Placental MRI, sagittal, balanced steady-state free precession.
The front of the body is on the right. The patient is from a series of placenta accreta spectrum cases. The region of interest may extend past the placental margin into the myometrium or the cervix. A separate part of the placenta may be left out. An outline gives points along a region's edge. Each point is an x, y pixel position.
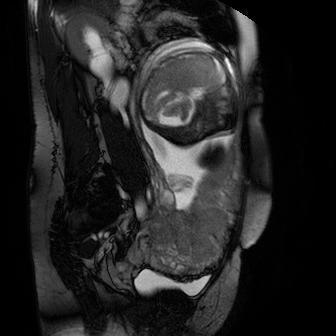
The region of interest for placenta accreta fills about 8% of the picture.
Region of interest for placenta accreta: outline (239, 128) (232, 150) (203, 178) (186, 214) (172, 207) (162, 173) (151, 166) (149, 216) (131, 251) (137, 268) (178, 282) (194, 281) (213, 272) (235, 227) (242, 195).